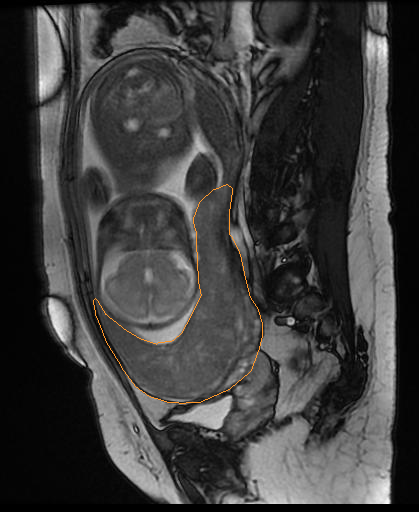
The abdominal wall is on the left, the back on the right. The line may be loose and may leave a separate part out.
MRI of the pelvis in pregnancy, sagittal plane, balanced turbo field echo, with an outline drawn in.
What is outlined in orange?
The placental region of interest. It fills about 7% of the picture.